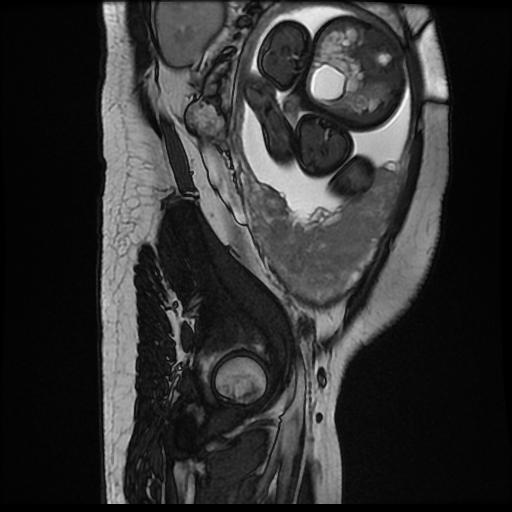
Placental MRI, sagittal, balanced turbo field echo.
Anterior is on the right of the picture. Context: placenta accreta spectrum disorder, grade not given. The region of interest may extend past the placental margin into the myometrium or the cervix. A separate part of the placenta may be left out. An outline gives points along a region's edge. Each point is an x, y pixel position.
Measurements: From top to bottom the region of interest for placenta accreta covers roughly 30% of the picture.
Position of the region of interest for placenta accreta: outline 242,158 241,183 248,217 278,275 293,292 316,303 330,304 349,292 371,263 395,203 398,179 380,166 374,183 362,196 347,200 327,222 308,226 291,219 283,198 271,185 257,180.